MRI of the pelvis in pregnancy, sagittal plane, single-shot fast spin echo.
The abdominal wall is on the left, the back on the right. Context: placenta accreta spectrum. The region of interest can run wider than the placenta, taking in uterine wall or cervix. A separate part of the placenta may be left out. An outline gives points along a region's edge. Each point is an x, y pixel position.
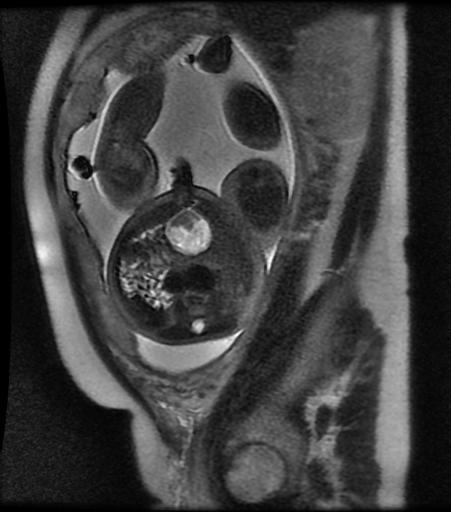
The region of interest for placenta accreta is at most about 15% as thick as it is long. It fills about 5% of the picture.
Position of the region of interest for placenta accreta: outline 164,12 192,13 225,28 214,33 193,28 172,55 150,68 126,66 112,60 105,67 100,96 91,120 78,128 67,142 62,172 66,191 96,263 101,286 117,306 130,335 137,354 135,366 129,365 107,341 90,309 52,189 50,136 67,83 93,50 122,26.